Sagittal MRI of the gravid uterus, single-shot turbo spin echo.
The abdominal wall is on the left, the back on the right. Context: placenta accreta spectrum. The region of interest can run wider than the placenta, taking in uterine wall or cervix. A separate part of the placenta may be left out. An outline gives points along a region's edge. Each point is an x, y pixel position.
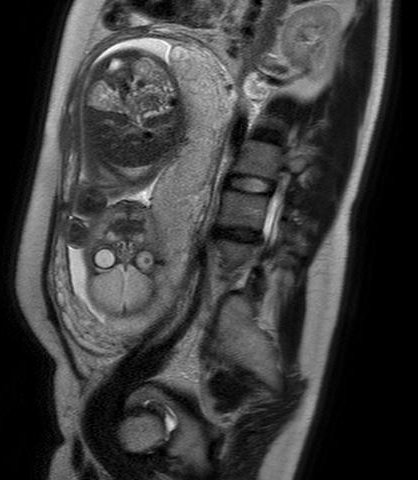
Placenta accreta region of interest: outline (176, 33) (202, 40) (219, 54) (231, 71) (240, 97) (232, 103) (212, 194) (183, 286) (163, 316) (143, 330) (122, 332) (111, 319) (142, 318) (159, 302) (165, 281) (160, 220) (153, 197) (164, 168) (184, 143) (189, 127) (170, 58) (168, 34).
The region takes up about 6% of the picture's area.